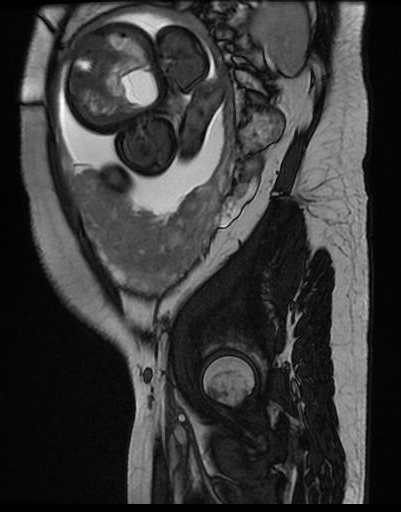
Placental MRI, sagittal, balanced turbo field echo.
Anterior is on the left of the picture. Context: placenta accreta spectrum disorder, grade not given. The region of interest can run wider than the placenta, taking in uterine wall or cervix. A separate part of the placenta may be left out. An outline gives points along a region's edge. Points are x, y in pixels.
Position of the placental region of interest: outline (226, 162) (228, 180) (215, 229) (199, 261) (161, 294) (150, 296) (120, 287) (85, 239) (71, 178) (81, 169) (91, 168) (96, 179) (110, 192) (123, 196) (131, 208) (157, 217) (176, 212) (186, 195) (199, 184) (208, 184).
- From top to bottom the region covers roughly 25% of the picture.
- It takes up about 5% of the picture's area.